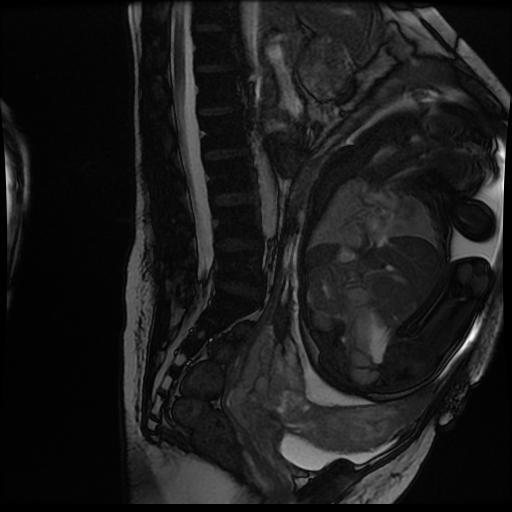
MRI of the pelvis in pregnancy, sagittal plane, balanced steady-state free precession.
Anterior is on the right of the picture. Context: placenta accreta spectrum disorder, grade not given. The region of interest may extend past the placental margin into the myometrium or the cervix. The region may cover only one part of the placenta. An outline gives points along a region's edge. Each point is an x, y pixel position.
Region of interest for placenta accreta: outline (281, 288) (231, 374) (231, 419) (250, 438) (288, 434) (325, 449) (367, 452) (390, 445) (431, 408) (442, 383) (370, 407) (313, 407) (300, 388) (288, 292).
- At its thickest the region measures about 35% of its long extent.